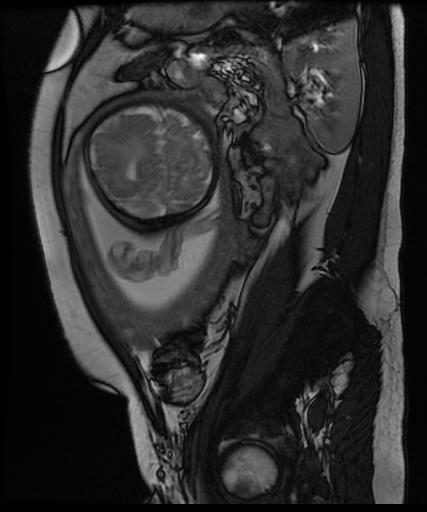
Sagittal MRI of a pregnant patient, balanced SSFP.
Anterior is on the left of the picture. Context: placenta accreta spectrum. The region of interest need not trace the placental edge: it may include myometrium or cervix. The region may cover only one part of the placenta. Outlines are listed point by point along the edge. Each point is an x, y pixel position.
Position of the placental region of interest: outline 78,133 79,191 91,242 101,268 125,302 141,310 165,308 202,276 215,241 222,168 227,171 234,213 233,250 213,301 201,318 161,335 156,348 137,350 116,332 85,276 69,234 62,187.
From top to bottom the region covers roughly 40% of the picture. It takes up about 4% of the picture's area.